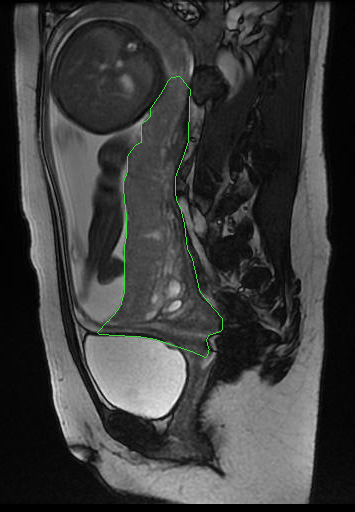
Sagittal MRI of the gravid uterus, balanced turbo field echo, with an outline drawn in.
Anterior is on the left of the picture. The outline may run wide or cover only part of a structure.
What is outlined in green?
The placental region of interest. It spans about 55% of the picture's height.